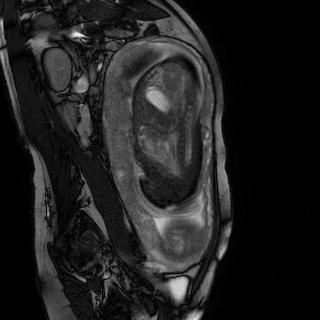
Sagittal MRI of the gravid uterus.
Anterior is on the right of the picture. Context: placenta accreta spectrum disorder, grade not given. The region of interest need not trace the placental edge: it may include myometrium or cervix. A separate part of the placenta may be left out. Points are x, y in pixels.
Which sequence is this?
BTFE (balanced gradient echo).
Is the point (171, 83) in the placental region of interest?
No, it is outside.
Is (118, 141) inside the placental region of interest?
Yes, it is inside.